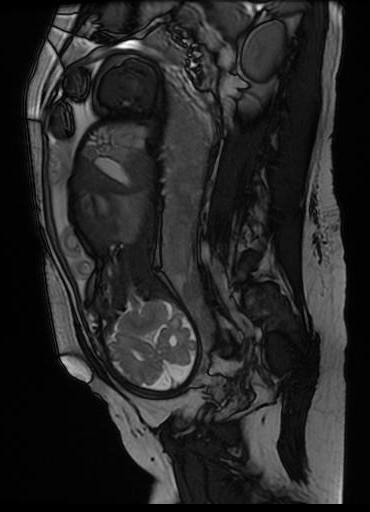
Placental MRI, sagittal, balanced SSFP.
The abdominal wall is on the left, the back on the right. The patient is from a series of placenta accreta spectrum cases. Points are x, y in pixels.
Position of the placenta: (185, 175) and (181, 226).
Position of the iliopsoas muscle: (234, 193).
Position of the fetal trunk: (125, 210).
Position of the paraspinal muscle: (285, 213).
Position of the subcutaneous fat: (314, 267), (321, 407), (149, 451) and (322, 482).
Position of the gluteal muscle: (291, 445).